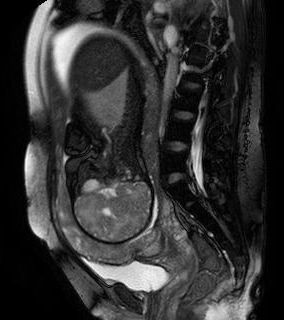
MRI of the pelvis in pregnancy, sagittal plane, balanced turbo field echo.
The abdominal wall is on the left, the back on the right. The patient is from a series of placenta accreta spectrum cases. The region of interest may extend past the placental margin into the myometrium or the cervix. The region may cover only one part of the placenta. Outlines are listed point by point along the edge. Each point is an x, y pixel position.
Measurements: From top to bottom the placenta accreta region of interest covers roughly 65% of the picture. It fills about 7% of the picture.
Position of the placenta accreta region of interest: outline (146, 64) (151, 69) (159, 89) (160, 105) (156, 129) (159, 185) (173, 202) (175, 214) (194, 254) (193, 263) (189, 268) (182, 270) (138, 258) (131, 259) (124, 264) (111, 261) (89, 261) (69, 244) (62, 232) (56, 212) (56, 180) (60, 164) (68, 208) (79, 230) (93, 241) (105, 247) (116, 248) (146, 236) (156, 223) (158, 197) (143, 155).